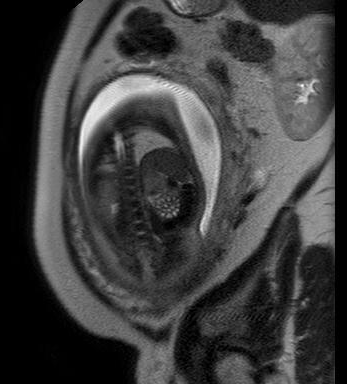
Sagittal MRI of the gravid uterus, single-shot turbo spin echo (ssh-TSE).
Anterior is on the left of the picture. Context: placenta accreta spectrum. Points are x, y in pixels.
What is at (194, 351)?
Hip or thigh muscle.
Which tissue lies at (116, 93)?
Amniotic fluid.
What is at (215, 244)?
Myometrium.
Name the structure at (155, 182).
Fetal trunk.
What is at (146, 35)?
Maternal bowel.